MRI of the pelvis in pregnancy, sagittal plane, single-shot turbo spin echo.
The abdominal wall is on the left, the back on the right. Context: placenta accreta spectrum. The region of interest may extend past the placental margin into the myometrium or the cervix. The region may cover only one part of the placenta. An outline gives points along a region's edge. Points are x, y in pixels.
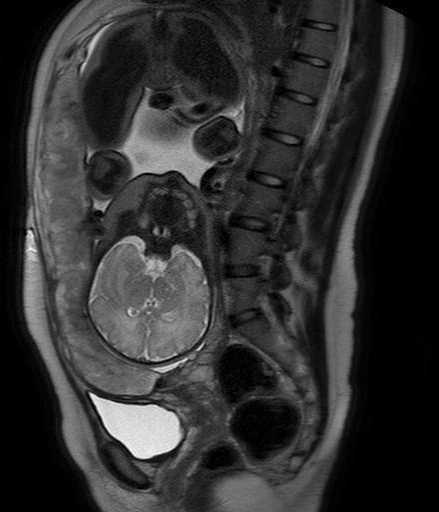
Position of the placenta accreta region of interest: outline 83,50 76,107 86,148 84,177 91,198 85,216 89,257 79,299 82,319 106,352 128,364 163,374 188,362 202,366 227,407 221,423 202,430 175,404 115,396 92,388 64,353 36,225 33,185 36,141 48,85 64,63.
- At its thickest the region measures about 15% of its long extent.